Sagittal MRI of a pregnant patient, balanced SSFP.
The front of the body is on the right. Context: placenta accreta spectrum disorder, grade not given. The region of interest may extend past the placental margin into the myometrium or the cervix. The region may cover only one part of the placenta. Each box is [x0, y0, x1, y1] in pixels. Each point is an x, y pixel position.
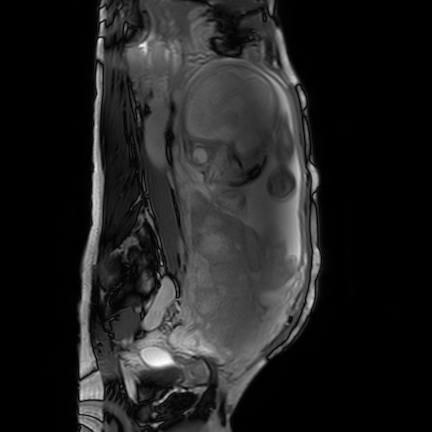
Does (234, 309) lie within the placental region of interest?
Yes, it lies within the region.
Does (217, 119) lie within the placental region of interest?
No, it is outside.
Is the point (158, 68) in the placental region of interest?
No.
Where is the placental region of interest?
Placental region of interest: box [169, 171, 303, 370].